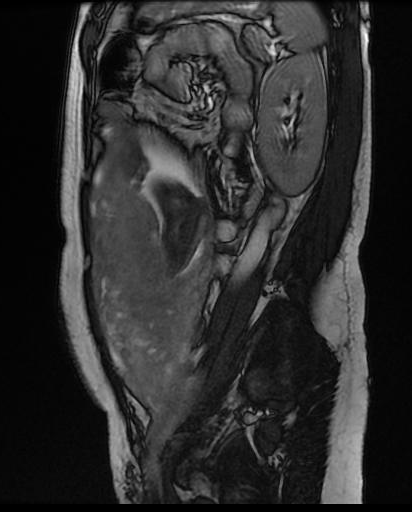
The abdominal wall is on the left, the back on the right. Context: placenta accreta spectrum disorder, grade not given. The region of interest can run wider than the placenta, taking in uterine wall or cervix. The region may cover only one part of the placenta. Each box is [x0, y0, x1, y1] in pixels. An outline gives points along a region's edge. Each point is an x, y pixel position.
MRI of the pelvis in pregnancy, sagittal plane, BTFE (balanced gradient echo), slices from one side toward the other.
Image 1: region of interest for placenta accreta, box [90, 187, 209, 382].
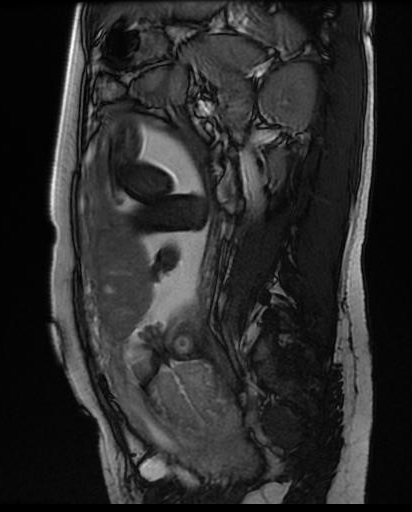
Image 2: region of interest, outline 94,159 110,205 131,226 146,257 146,307 123,333 115,353 171,442 184,450 200,451 237,450 247,445 247,458 230,465 195,465 147,447 125,422 87,326 77,197.
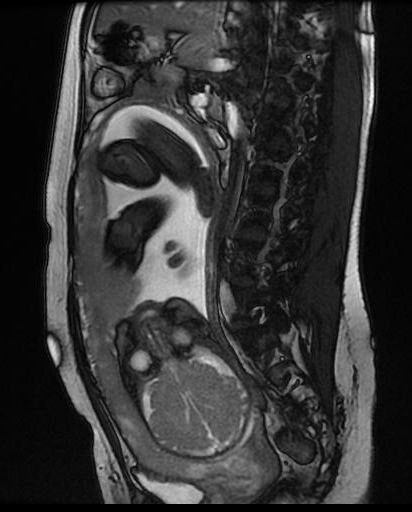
Image 3: region of interest, outline 93,138 92,173 102,189 104,209 97,235 99,264 103,272 135,285 116,308 110,339 138,419 169,457 216,464 248,449 261,413 266,443 279,464 274,477 261,489 232,490 209,482 150,482 122,435 82,338 80,281 73,253 75,170.
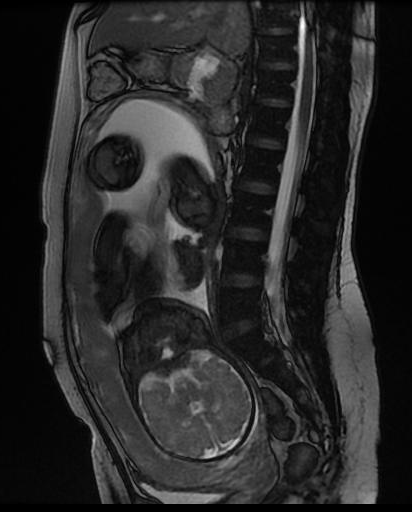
Image 4: region of interest, outline 91,190 101,195 102,216 92,234 85,277 110,344 126,406 143,441 160,456 179,466 215,468 228,466 262,431 275,460 272,477 247,486 164,490 149,483 122,448 109,418 87,383 76,347 65,282 66,241.
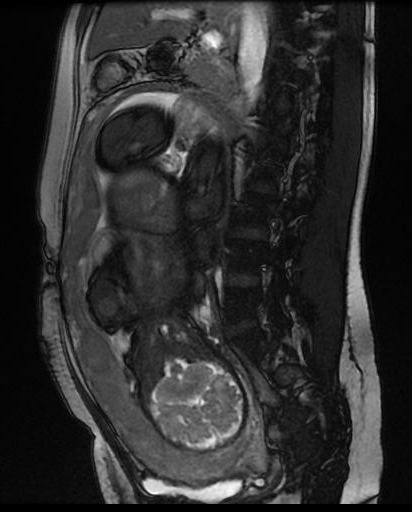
Image 5: region of interest, outline 94,119 88,160 97,194 97,217 80,257 77,289 84,310 111,348 133,404 155,435 181,455 225,453 260,426 231,474 198,490 169,486 124,444 90,390 70,341 60,285 61,245 74,162.
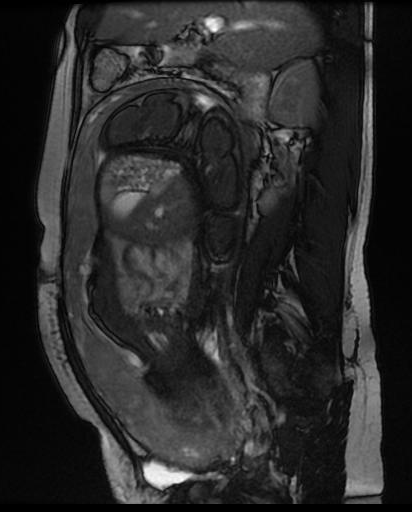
Image 6: region of interest, outline 93,125 89,236 81,272 90,328 130,366 171,425 201,434 225,433 232,418 234,380 238,406 246,417 244,438 232,459 204,471 174,470 157,460 122,426 92,386 79,359 64,301 65,212 74,150 83,131.
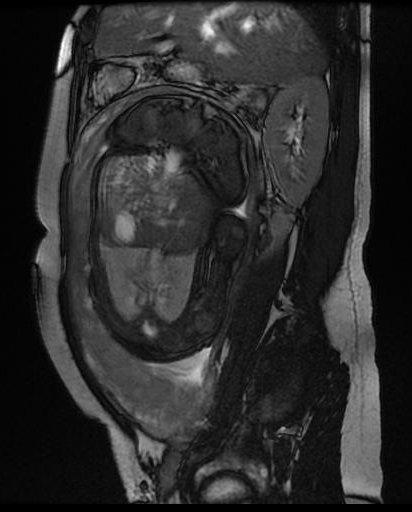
Image 7: region of interest, outline 93,152 86,162 86,291 92,310 107,334 140,363 163,378 210,389 193,421 167,437 146,433 97,381 69,317 69,182 73,160.
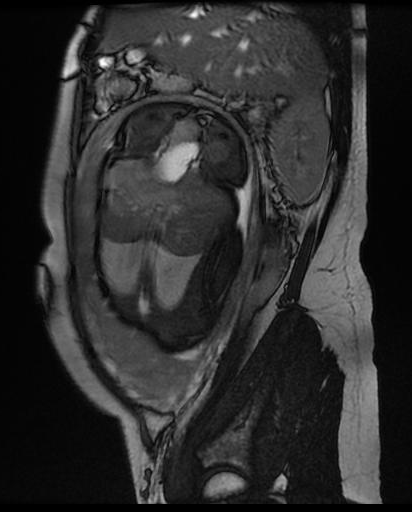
Image 8: region of interest, outline 108,125 99,150 88,204 90,240 100,295 120,329 149,340 175,363 212,354 198,390 170,412 156,412 135,403 120,386 104,366 90,338 79,301 73,172 98,133.
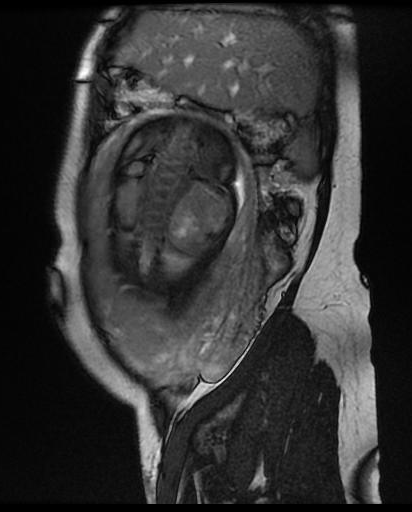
Image 9: region of interest, outline 114,148 106,177 105,248 114,282 129,303 158,321 182,324 193,314 215,269 241,244 218,276 216,322 208,343 199,355 191,378 176,383 131,362 109,335 95,301 90,268 89,208.